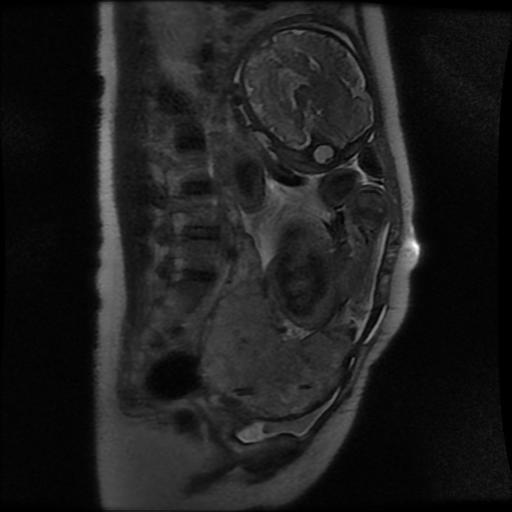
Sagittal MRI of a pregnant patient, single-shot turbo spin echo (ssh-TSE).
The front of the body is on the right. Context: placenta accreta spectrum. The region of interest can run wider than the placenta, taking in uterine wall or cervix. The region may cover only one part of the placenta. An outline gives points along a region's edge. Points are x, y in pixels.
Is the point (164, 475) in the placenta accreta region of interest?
No, it is outside.
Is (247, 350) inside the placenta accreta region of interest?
Yes, it lies within the region.
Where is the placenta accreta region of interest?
Placenta accreta region of interest: outline (236, 227) (234, 262) (199, 333) (205, 384) (241, 410) (300, 413) (324, 400) (344, 376) (352, 326) (283, 341) (264, 305) (252, 244).